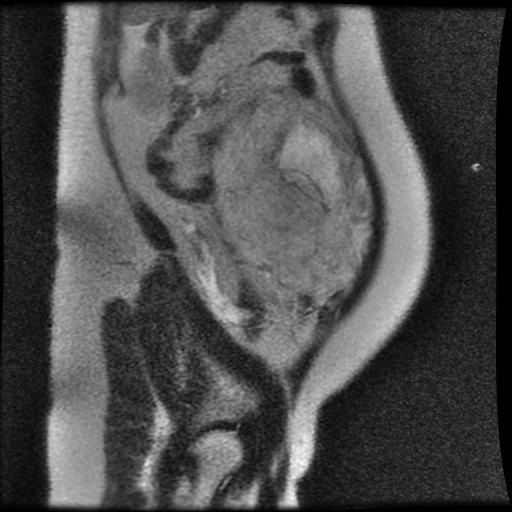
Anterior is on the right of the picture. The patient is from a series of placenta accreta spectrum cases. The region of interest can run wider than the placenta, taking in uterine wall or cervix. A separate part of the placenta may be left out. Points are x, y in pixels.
Sagittal MRI of a pregnant patient.
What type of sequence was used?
Single-shot TSE.
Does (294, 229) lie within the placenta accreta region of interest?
Yes, it is inside.